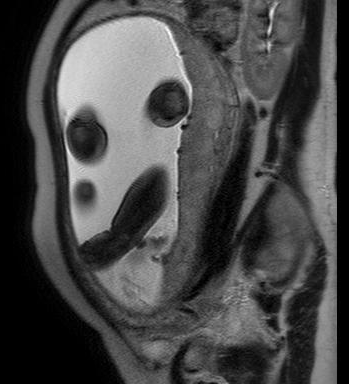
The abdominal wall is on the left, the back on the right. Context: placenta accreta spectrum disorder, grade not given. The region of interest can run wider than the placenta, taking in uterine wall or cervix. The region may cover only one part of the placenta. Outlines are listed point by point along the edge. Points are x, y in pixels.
MRI of the pelvis in pregnancy, sagittal plane, single-shot turbo spin echo (ssh-TSE).
Placenta accreta region of interest: outline 171,16 190,28 213,52 228,74 237,95 237,107 230,155 205,212 191,276 176,302 164,309 165,260 173,253 183,231 181,153 195,96 173,35.
- The region takes up about 7% of the picture's area.